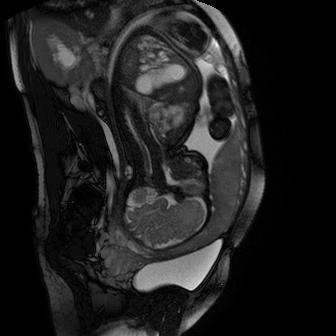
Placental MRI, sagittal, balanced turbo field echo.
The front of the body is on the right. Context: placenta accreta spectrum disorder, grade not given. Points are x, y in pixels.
Position of the fetal trunk: (192, 83).
Position of the fetal face or neck: (173, 151) and (194, 188).
Position of the placenta: (229, 156) and (233, 201).
Position of the maternal bladder: (189, 276).